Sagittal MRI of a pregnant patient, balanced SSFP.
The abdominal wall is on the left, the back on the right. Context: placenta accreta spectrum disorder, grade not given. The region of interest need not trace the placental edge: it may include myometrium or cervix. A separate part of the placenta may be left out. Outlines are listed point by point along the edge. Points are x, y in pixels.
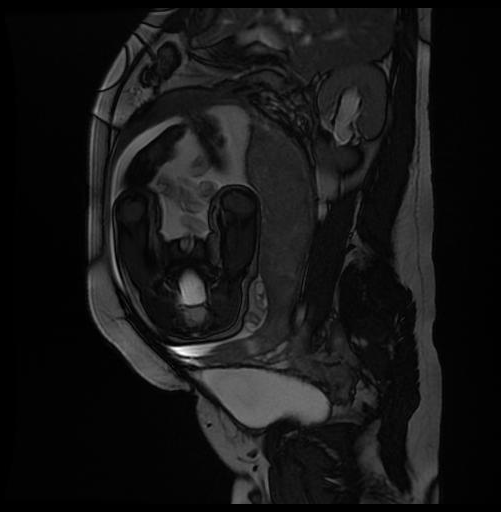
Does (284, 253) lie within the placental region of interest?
Yes.
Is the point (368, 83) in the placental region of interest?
No, it lies outside the region.
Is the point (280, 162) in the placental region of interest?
Yes, it lies within the region.
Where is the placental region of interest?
Placental region of interest: outline (258, 108) (277, 120) (300, 145) (310, 167) (314, 212) (303, 301) (304, 352) (310, 356) (331, 353) (346, 367) (345, 392) (330, 399) (315, 386) (283, 373) (257, 367) (208, 366) (198, 358) (210, 348) (231, 345) (254, 333) (270, 310) (262, 271) (267, 213) (261, 192) (247, 171).